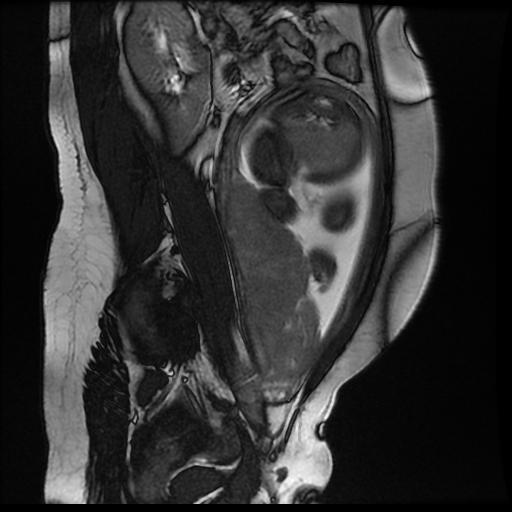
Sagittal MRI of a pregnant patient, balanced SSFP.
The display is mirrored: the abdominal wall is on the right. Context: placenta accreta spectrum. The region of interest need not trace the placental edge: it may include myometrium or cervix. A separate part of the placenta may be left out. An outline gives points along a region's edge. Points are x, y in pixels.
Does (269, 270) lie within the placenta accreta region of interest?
Yes, it is inside.
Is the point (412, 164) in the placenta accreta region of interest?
No.
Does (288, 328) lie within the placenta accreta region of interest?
Yes, it is inside.
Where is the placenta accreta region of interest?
Placenta accreta region of interest: outline 226,165 217,168 215,206 246,339 259,389 269,402 282,403 294,397 318,354 313,301 302,291 307,270 288,229.